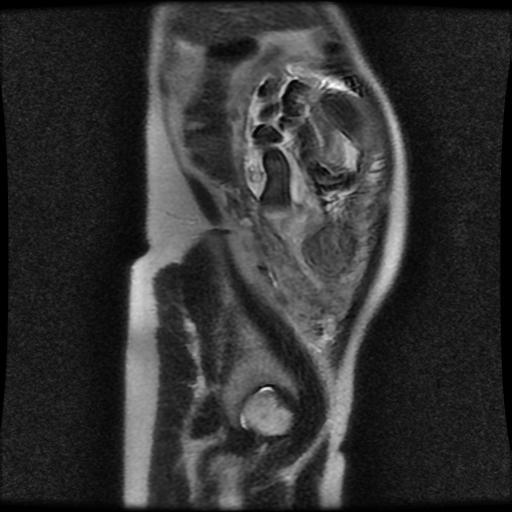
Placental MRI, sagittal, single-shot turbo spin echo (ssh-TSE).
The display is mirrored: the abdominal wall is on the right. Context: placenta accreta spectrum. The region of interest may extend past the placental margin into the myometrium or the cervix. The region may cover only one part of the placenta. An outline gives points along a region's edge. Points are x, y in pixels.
Measurements: From top to bottom the placental region of interest covers roughly 30% of the picture.
Position of the placental region of interest: outline 362,182 346,195 355,231 352,258 336,280 320,288 270,231 254,206 275,287 296,320 328,326 351,302 371,259 378,226 375,199.